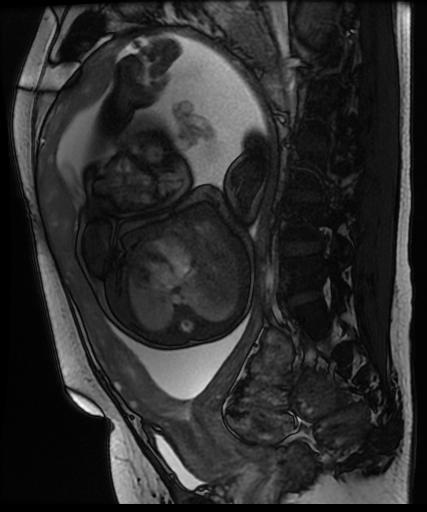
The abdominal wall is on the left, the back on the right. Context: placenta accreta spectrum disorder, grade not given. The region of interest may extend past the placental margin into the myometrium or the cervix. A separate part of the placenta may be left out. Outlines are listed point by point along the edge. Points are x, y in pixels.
Sagittal MRI of the gravid uterus, balanced turbo field echo.
The region of interest for placenta accreta spans about 85% of the picture's height.
Region of interest for placenta accreta: outline (120, 35) (126, 37) (113, 55) (104, 88) (70, 115) (56, 147) (55, 175) (70, 205) (75, 261) (101, 320) (143, 368) (154, 386) (177, 402) (192, 401) (215, 380) (236, 349) (257, 304) (260, 326) (222, 396) (225, 423) (246, 457) (245, 466) (235, 469) (192, 471) (162, 431) (145, 421) (114, 389) (88, 338) (46, 237) (36, 170) (44, 121) (59, 93) (75, 82) (81, 69) (99, 49).